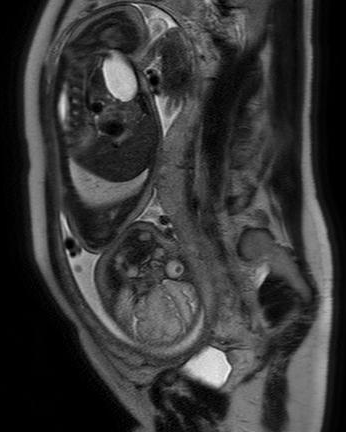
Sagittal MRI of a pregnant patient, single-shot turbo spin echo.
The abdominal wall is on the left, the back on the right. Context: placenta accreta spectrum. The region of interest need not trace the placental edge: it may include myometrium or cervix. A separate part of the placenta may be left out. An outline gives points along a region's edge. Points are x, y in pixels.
- The region of interest for placenta accreta is at most about 15% as thick as it is long.
Position of the region of interest for placenta accreta: outline 202,96 193,173 197,213 214,284 215,321 211,329 192,265 161,200 159,189 166,139 172,122 188,105.